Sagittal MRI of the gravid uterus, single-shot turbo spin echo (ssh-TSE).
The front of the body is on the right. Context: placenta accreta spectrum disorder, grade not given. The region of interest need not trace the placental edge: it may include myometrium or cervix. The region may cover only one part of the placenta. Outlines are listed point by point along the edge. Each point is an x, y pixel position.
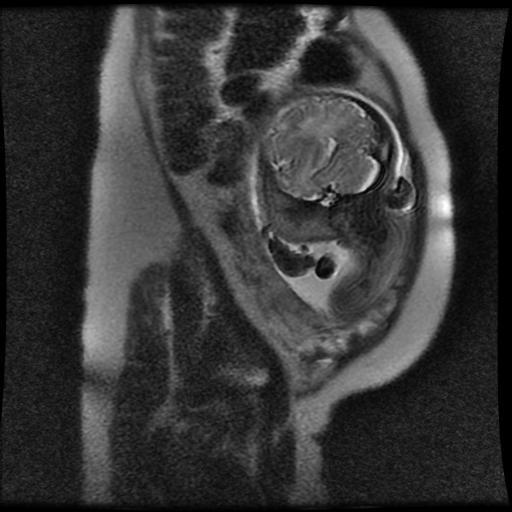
The placenta accreta region of interest takes up about 3% of the picture's area.
Placenta accreta region of interest: outline 250,138 234,202 234,241 255,298 285,345 301,355 318,355 363,338 389,294 364,316 335,323 284,282 251,218 247,191.